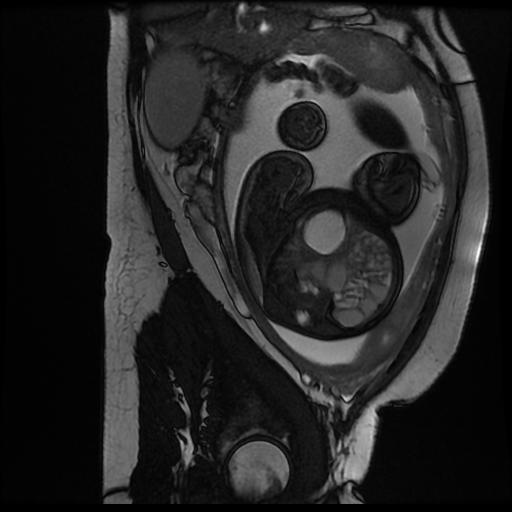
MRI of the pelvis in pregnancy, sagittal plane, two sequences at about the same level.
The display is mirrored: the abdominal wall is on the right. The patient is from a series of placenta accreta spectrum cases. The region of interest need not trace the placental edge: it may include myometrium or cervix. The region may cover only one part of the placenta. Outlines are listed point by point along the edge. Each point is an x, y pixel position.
Image 1, balanced steady-state free precession: placental region of interest, outline 323,28 301,34 292,46 298,50 327,54 364,81 392,92 411,83 419,95 425,120 443,162 443,201 402,298 391,315 368,335 360,355 330,367 321,378 335,394 341,393 346,399 385,368 408,336 443,249 455,202 458,164 450,110 421,64 395,40 384,35 368,30.
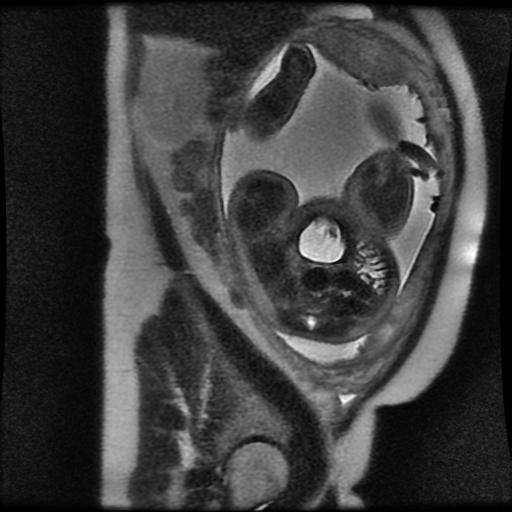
Image 2, single-shot fast spin echo: region of interest, outline 356,23 319,23 303,27 293,34 292,40 309,42 327,50 371,82 408,83 422,97 444,151 443,188 435,231 400,300 360,355 360,362 382,355 406,335 430,293 454,210 457,140 446,93 430,66 395,41.